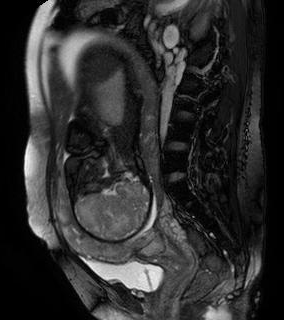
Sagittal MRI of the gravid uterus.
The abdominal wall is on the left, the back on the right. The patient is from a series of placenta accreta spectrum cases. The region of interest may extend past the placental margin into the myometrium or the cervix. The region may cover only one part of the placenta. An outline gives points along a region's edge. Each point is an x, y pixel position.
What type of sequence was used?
Balanced turbo field echo.
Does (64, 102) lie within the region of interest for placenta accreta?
No.
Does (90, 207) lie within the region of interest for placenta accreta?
No.
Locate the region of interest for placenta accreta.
Region of interest for placenta accreta: outline (134, 50) (153, 75) (160, 95) (159, 181) (169, 200) (171, 213) (195, 254) (194, 264) (184, 270) (174, 272) (139, 258) (114, 263) (87, 257) (77, 253) (64, 239) (58, 225) (52, 186) (62, 158) (62, 179) (68, 207) (75, 225) (92, 241) (101, 244) (129, 243) (145, 233) (155, 220) (158, 212) (157, 195) (142, 138) (143, 86).